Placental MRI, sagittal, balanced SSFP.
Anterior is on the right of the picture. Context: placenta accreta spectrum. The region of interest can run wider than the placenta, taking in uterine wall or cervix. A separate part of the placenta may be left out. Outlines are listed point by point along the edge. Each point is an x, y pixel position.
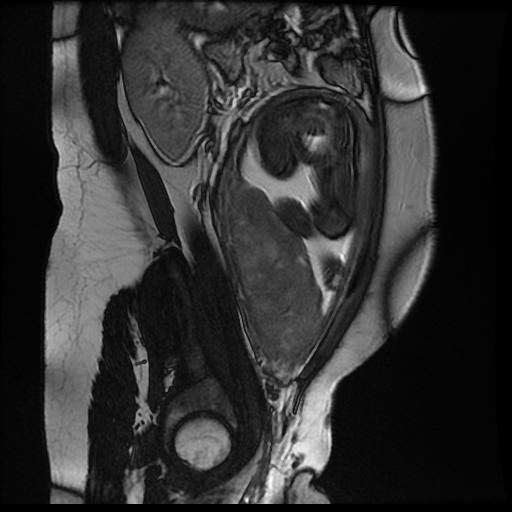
Position of the placenta accreta region of interest: outline 226,171 216,174 212,201 226,265 259,364 285,383 324,335 320,292 301,241 277,219 264,193.
- From top to bottom the region covers roughly 40% of the picture.
- At its thickest the region measures about 35% of its long extent.